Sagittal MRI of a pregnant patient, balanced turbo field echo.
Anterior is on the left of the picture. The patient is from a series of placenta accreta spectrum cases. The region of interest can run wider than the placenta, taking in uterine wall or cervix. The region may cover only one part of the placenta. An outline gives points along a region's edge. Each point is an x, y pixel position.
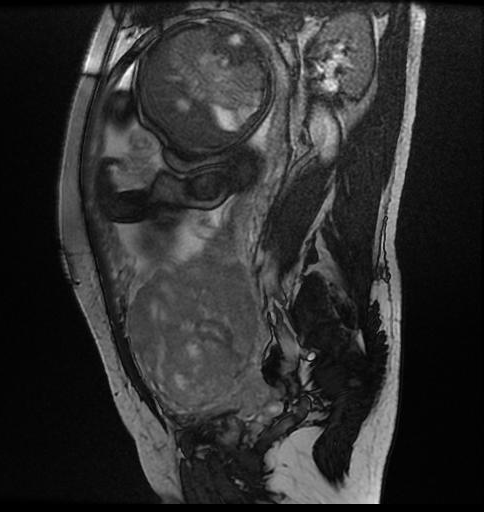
The placenta accreta region of interest takes up about 9% of the picture's area.
Position of the placenta accreta region of interest: outline 265,202 254,261 271,334 261,368 278,407 264,421 229,412 177,424 159,406 130,352 125,326 133,299 154,271 174,271 197,257 234,216.